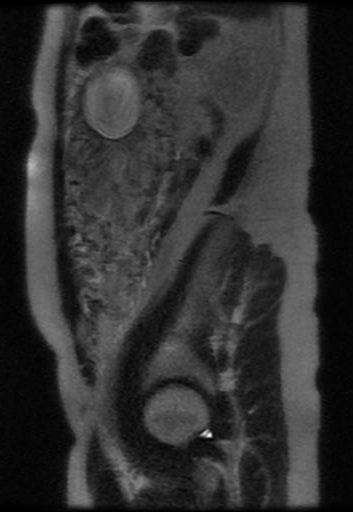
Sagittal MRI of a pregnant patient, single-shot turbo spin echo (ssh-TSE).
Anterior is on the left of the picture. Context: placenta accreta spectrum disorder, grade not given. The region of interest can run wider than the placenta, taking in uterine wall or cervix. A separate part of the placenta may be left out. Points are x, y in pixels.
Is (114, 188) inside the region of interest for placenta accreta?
Yes, it is inside.
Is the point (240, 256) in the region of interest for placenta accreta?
No, it lies outside the region.